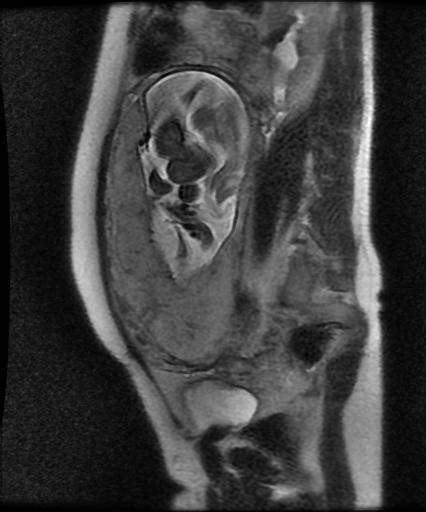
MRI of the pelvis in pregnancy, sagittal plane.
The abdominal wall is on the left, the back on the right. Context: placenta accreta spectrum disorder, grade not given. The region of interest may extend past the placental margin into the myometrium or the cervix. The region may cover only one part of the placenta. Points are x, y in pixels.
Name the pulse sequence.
Single-shot TSE.
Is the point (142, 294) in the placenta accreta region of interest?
Yes, it lies within the region.
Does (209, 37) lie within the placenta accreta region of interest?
No, it is outside.
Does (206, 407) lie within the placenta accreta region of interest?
No, it is outside.